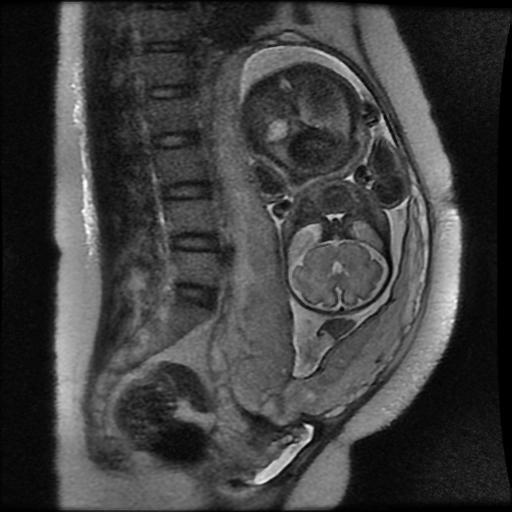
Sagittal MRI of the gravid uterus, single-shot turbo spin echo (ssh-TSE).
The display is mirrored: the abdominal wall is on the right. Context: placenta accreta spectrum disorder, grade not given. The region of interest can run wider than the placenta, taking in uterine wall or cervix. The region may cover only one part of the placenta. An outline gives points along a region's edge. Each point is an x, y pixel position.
Position of the region of interest for placenta accreta: outline 236,49 223,65 213,92 215,149 228,218 231,276 225,302 212,322 209,363 219,417 214,432 217,453 224,463 251,473 281,457 294,441 304,440 303,414 317,419 330,417 389,361 419,308 426,286 425,216 423,199 416,191 402,268 392,296 334,348 313,375 300,383 289,380 288,309 277,239 247,171 236,133.
The region takes up about 11% of the picture's area.